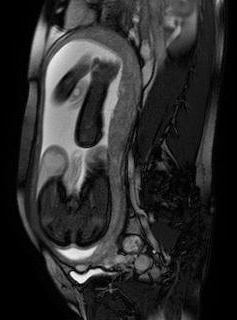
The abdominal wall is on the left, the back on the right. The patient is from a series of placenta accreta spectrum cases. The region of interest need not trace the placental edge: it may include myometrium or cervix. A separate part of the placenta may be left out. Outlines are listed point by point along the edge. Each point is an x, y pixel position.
Sagittal MRI of the gravid uterus, balanced turbo field echo.
Placenta accreta region of interest: outline 94,25 118,32 124,37 137,57 141,86 127,145 125,227 122,237 118,240 115,255 95,265 88,263 88,261 101,246 113,214 113,196 108,174 108,149 110,129 119,99 125,63 121,55 112,48 89,38 69,39 59,46 47,61 48,51 61,36 73,29.
Measurements: From top to bottom the region covers roughly 75% of the picture.